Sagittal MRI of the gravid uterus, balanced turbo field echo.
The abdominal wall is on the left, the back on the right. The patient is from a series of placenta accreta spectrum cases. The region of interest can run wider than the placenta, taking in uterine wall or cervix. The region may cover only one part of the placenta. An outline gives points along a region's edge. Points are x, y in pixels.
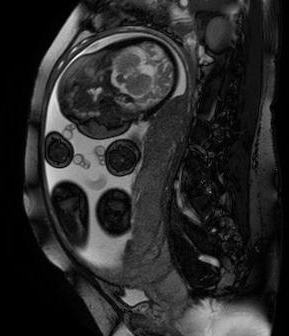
- At its thickest the region of interest for placenta accreta measures about 25% of its long extent.
- It fills about 9% of the picture.
Region of interest for placenta accreta: outline 186,93 195,96 193,119 185,155 168,194 168,250 189,290 187,300 172,303 154,299 144,287 124,285 123,259 133,237 136,217 131,195 141,170 148,128 168,104.